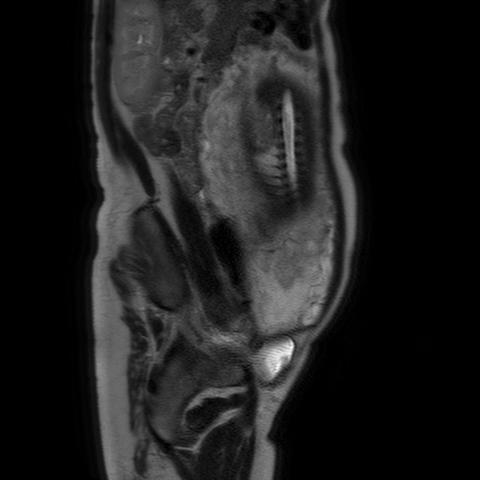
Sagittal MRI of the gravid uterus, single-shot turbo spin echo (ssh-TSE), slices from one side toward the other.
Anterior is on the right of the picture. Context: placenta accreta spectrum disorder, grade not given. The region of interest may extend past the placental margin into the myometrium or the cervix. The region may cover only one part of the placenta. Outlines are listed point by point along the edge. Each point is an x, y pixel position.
Image 1: region of interest for placenta accreta, outline 222,67 201,110 198,148 206,194 236,224 253,298 278,333 319,317 334,267 334,203 325,183 310,212 290,231 275,241 260,239 236,142 236,81.
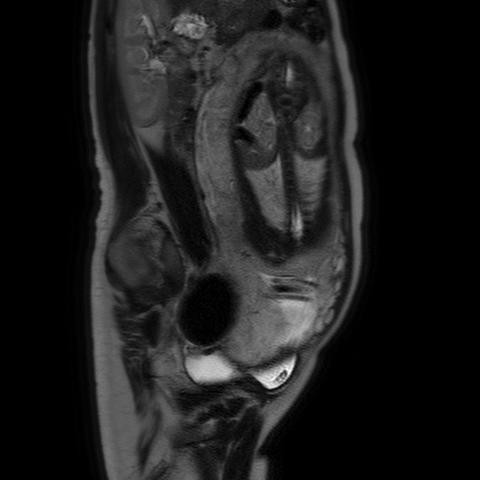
Image 2: region of interest, outline 244,45 229,55 212,82 201,107 199,137 203,202 226,271 243,296 229,342 235,366 267,362 290,346 290,324 232,236 233,194 222,145.
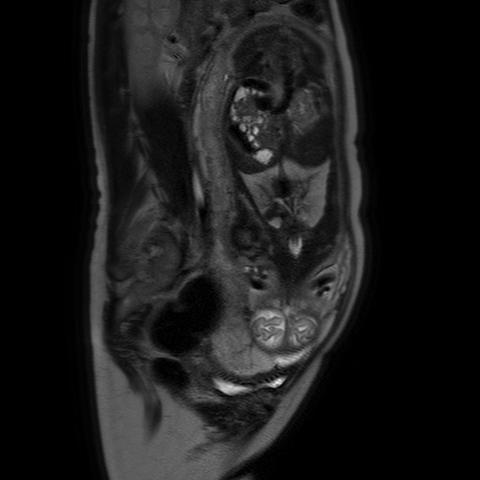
Image 3: region of interest, outline 215,50 195,99 193,135 207,216 210,272 221,285 222,320 213,348 217,368 222,375 241,385 259,384 283,370 268,362 247,330 242,278 223,248 222,197 214,144 221,62 220,53.
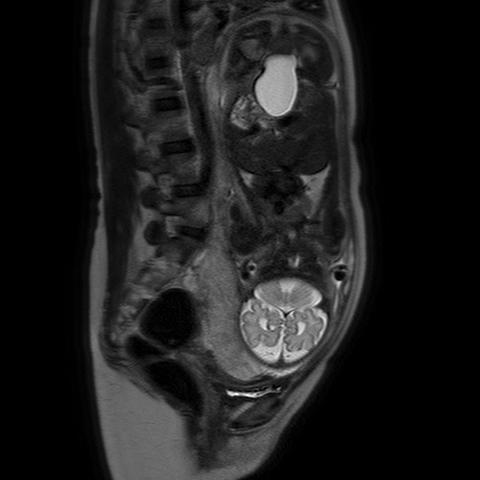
Image 4: region of interest, outline 214,63 206,70 216,184 214,230 187,269 186,279 186,288 199,300 204,340 179,352 214,380 249,382 263,377 243,350 235,324 236,283 226,262 228,165 221,147.
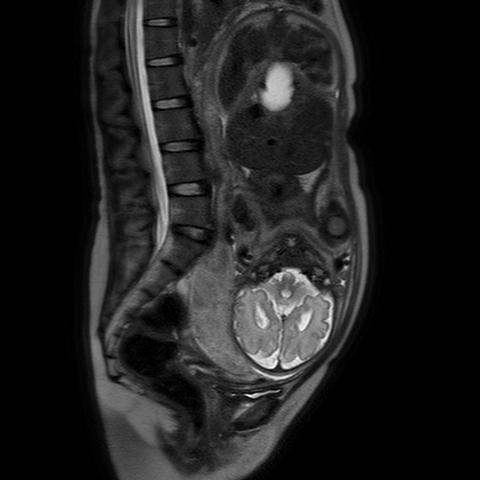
Image 5: region of interest, outline 216,41 203,68 202,108 211,156 221,180 219,244 190,271 179,292 190,314 190,342 183,343 185,366 205,380 237,386 263,380 244,369 227,324 232,243 227,227 229,169 213,88.
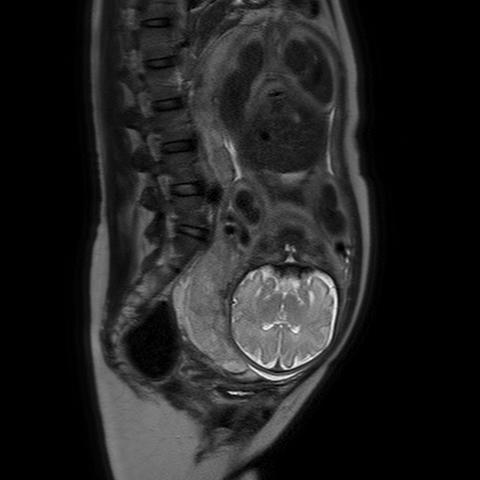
Image 6: region of interest, outline 241,26 234,27 204,52 191,94 220,205 202,257 182,277 176,312 189,353 178,370 191,382 211,385 239,385 259,379 245,367 229,342 222,312 236,262 223,224 233,172 211,100 213,86 240,37.
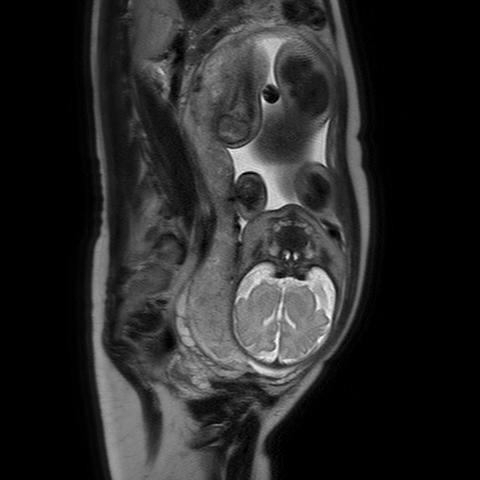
Image 7: region of interest, outline 236,31 206,51 190,81 183,112 216,227 203,261 186,282 178,321 190,349 218,374 233,377 250,373 228,335 235,235 228,204 227,158 216,142 211,114 216,88 240,38.
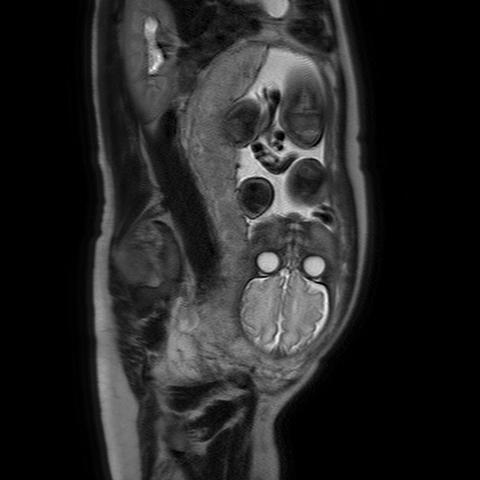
Image 8: region of interest, outline 250,35 218,54 192,89 179,123 190,171 214,229 218,261 199,319 204,351 213,366 274,379 293,370 302,352 284,358 260,356 238,334 234,303 244,264 243,223 233,196 231,154 222,141 220,126 222,108 236,100 253,77 263,51 258,39.
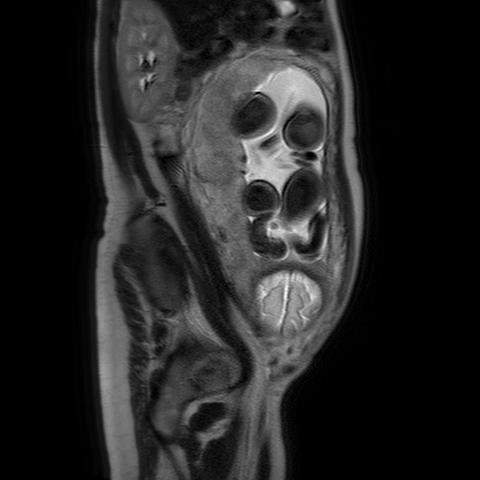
Image 9: region of interest, outline 273,46 241,46 215,66 191,91 179,128 187,190 214,236 242,310 248,314 249,257 241,205 244,162 241,148 231,138 229,123 235,101 293,61.
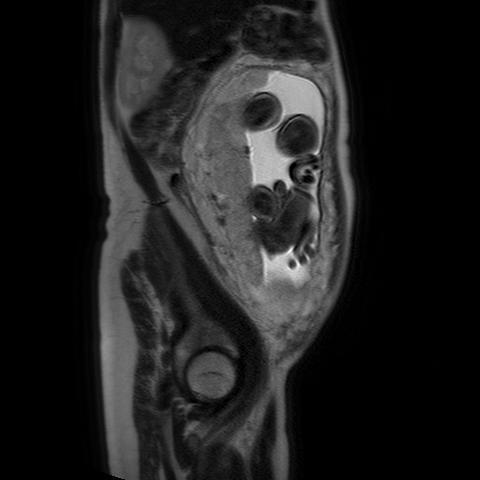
Image 10: region of interest, outline 245,51 209,78 189,124 184,155 187,195 211,253 255,307 262,265 250,234 242,110 268,66.
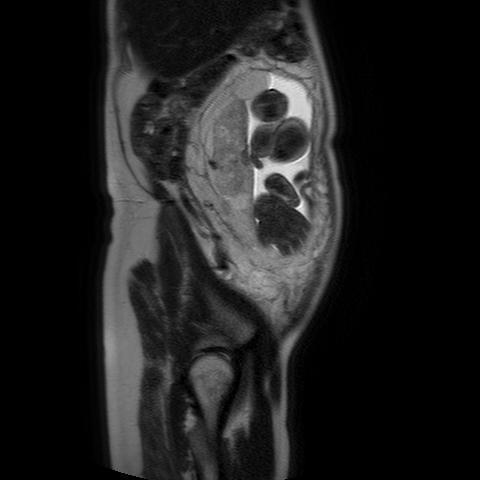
Image 11: region of interest, outline 232,97 200,107 190,129 187,175 213,216 239,218 250,188 244,108.